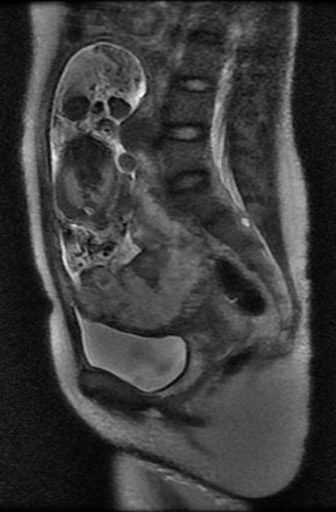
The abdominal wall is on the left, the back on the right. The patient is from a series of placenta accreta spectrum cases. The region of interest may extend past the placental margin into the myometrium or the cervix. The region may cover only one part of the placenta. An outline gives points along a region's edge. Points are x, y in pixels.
Sagittal MRI of a pregnant patient, two sequences at about the same level.
Image 1, single-shot turbo spin echo (ssh-TSE): placental region of interest, outline (140, 178) (193, 219) (220, 298) (250, 321) (244, 340) (218, 357) (208, 355) (192, 334) (144, 336) (89, 321) (73, 298) (82, 271) (99, 266) (115, 274) (141, 252) (130, 212).
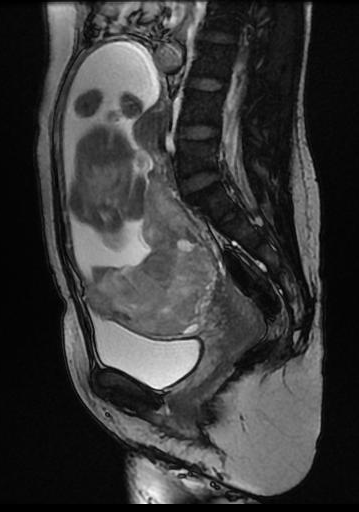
Image 2, balanced turbo field echo: region of interest, outline (163, 156) (176, 198) (207, 223) (226, 276) (256, 310) (257, 334) (238, 351) (142, 336) (96, 316) (85, 296) (84, 283) (147, 257) (147, 191).